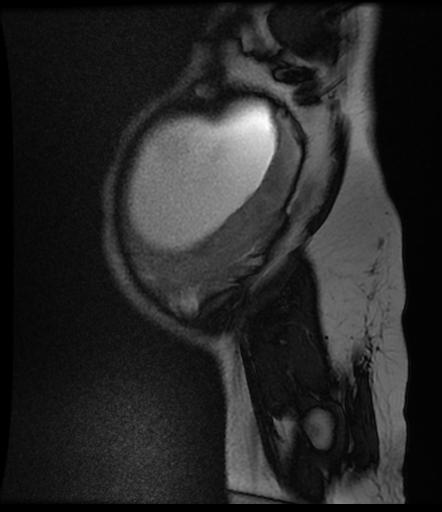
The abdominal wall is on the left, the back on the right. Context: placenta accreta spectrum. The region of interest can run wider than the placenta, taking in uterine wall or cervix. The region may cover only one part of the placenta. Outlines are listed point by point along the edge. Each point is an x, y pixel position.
Sagittal MRI of a pregnant patient, balanced turbo field echo.
The region of interest for placenta accreta fills about 5% of the picture.
Position of the region of interest for placenta accreta: outline (285, 105) (302, 151) (285, 198) (282, 232) (254, 270) (194, 314) (160, 307) (129, 269) (121, 242) (125, 219) (155, 254) (180, 253) (211, 237) (266, 177) (281, 134) (278, 109).